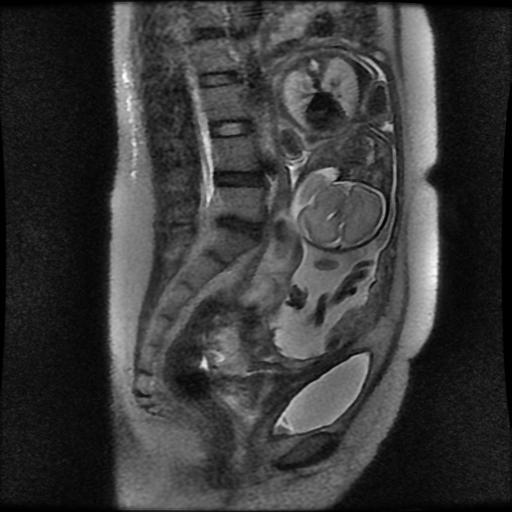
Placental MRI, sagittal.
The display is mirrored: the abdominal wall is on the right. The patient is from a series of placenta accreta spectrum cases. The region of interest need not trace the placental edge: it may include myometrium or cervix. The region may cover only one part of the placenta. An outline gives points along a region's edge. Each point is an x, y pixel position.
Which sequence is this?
Single-shot turbo spin echo.
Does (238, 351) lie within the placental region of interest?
Yes.
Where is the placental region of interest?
Placental region of interest: outline (282, 184) (269, 240) (228, 302) (203, 350) (205, 377) (220, 392) (223, 405) (238, 420) (264, 414) (282, 404) (298, 387) (350, 347) (369, 328) (383, 307) (391, 277) (394, 249) (389, 246) (364, 308) (344, 317) (328, 347) (315, 358) (289, 359) (267, 332) (264, 317) (281, 298) (301, 248) (292, 228).